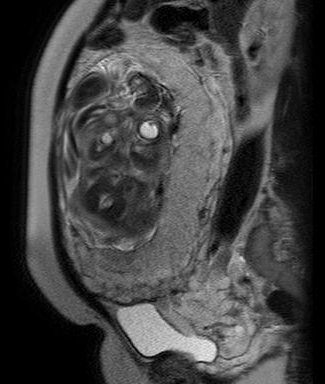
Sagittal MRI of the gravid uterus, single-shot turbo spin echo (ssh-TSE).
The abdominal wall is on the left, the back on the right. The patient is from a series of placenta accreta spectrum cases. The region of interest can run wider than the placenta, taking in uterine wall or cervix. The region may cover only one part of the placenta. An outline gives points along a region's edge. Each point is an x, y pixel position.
At its thickest the region of interest for placenta accreta measures about 25% of its long extent. It spans about 65% of the picture's height.
Region of interest for placenta accreta: outline 124,50 174,53 202,70 228,109 229,148 206,275 167,299 121,305 86,287 66,251 64,228 68,221 87,247 135,252 148,244 166,213 183,119 179,93 166,77.